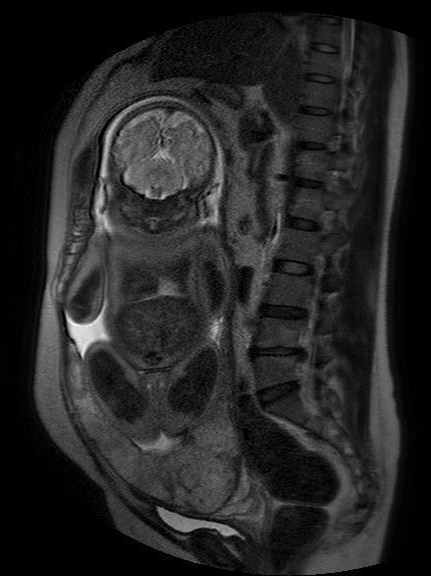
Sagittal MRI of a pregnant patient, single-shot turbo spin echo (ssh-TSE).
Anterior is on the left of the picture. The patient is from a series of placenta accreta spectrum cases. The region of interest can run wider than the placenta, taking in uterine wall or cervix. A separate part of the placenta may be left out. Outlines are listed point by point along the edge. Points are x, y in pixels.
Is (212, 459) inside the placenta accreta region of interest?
Yes, it lies within the region.
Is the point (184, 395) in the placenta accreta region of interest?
No, it lies outside the region.
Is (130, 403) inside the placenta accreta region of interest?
No.
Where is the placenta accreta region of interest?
Placenta accreta region of interest: outline (229, 336) (233, 339) (236, 425) (242, 462) (235, 488) (224, 505) (209, 514) (187, 512) (141, 491) (107, 464) (69, 395) (66, 378) (69, 343) (96, 408) (125, 438) (161, 457) (184, 448) (188, 437) (214, 416).